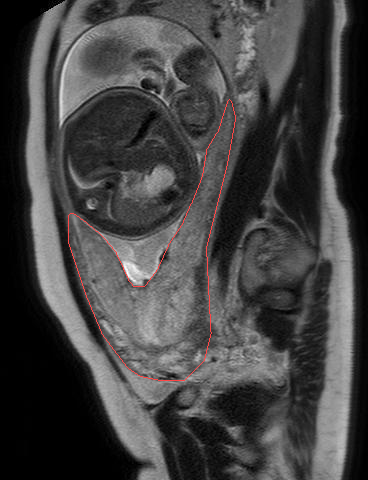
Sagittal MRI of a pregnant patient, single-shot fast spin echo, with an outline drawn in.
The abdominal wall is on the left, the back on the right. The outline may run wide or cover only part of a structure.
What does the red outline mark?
The placenta accreta region of interest. It spans about 60% of the picture's height.